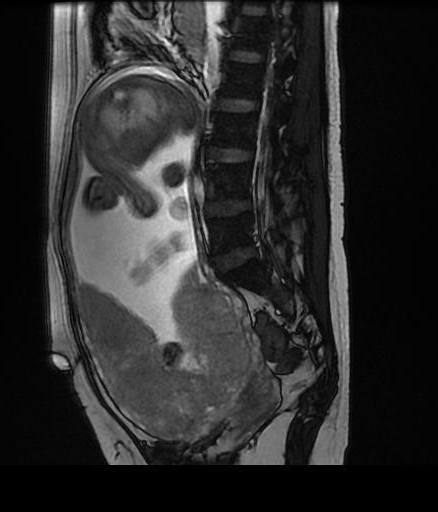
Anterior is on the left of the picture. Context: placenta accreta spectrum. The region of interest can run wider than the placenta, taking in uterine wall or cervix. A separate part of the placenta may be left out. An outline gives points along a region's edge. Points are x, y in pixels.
Sagittal MRI of a pregnant patient, balanced SSFP.
The placenta accreta region of interest spans about 35% of the picture's height. It takes up about 10% of the picture's area.
{"placenta accreta region of interest": "outline 208,257 239,293 259,334 261,363 281,385 277,408 240,442 227,418 190,443 137,428 103,386 77,315 79,286 101,290 149,325 160,359 197,367 201,363 174,317 174,295"}